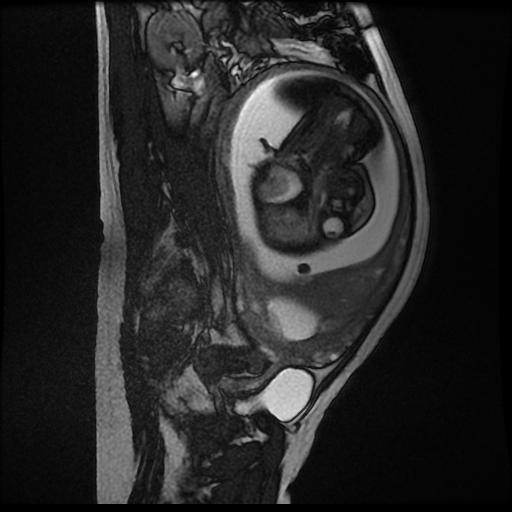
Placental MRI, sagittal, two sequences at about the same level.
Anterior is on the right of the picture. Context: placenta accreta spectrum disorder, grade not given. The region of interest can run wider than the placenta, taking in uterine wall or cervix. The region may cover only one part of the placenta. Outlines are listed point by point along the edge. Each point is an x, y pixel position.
Image 1, BTFE (balanced gradient echo): placenta accreta region of interest, outline 399,204 394,230 374,257 363,265 301,279 294,285 296,296 324,318 307,339 283,340 269,333 264,304 276,297 292,296 292,288 261,281 235,236 237,316 262,352 290,365 323,365 358,335 385,298 401,264 409,228 408,212.
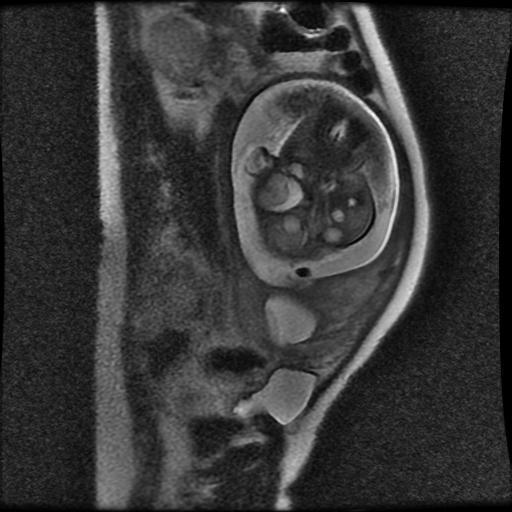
Image 2, single-shot turbo spin echo: region of interest, outline 399,214 396,221 394,217 389,241 371,264 315,280 308,289 298,291 317,318 316,328 302,342 288,346 270,344 261,315 265,298 272,292 254,274 236,239 231,304 239,326 270,362 297,369 319,366 344,349 377,314 401,264.